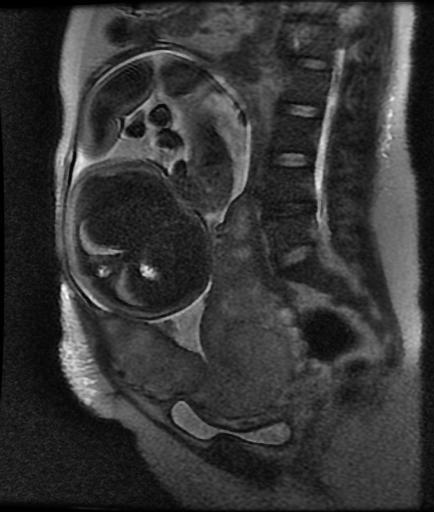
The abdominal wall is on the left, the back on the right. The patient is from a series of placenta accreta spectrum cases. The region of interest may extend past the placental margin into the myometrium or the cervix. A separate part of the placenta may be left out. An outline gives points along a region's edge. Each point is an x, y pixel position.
MRI of the pelvis in pregnancy, sagittal plane, single-shot fast spin echo.
- The region of interest for placenta accreta spans about 45% of the picture's height.
Region of interest for placenta accreta: outline (250, 191) (268, 265) (298, 314) (306, 352) (331, 376) (316, 418) (303, 428) (279, 420) (232, 429) (198, 413) (186, 398) (154, 400) (123, 377) (90, 315) (98, 308) (150, 326) (207, 363) (199, 331) (215, 243) (229, 205).